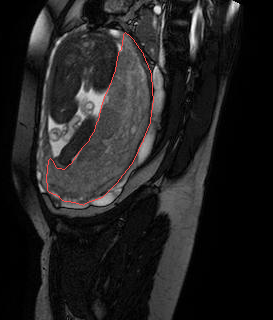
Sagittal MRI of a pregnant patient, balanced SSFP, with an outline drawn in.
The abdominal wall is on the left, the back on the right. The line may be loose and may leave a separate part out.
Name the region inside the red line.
The placental region of interest. At its thickest the region measures about 25% of its long extent.